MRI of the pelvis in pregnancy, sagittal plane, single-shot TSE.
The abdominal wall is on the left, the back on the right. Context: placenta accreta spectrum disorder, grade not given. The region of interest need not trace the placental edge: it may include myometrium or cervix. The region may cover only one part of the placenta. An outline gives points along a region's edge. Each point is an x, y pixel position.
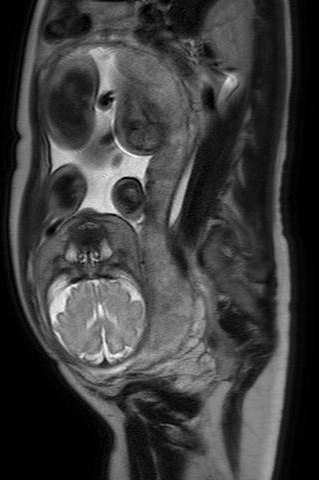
Placental region of interest: outline (124, 46) (157, 55) (183, 80) (197, 114) (195, 147) (165, 220) (165, 249) (201, 298) (205, 332) (188, 354) (138, 372) (130, 367) (153, 331) (144, 266) (150, 160) (163, 149) (168, 121) (162, 98) (117, 68).
Measurements: The region fills about 8% of the picture.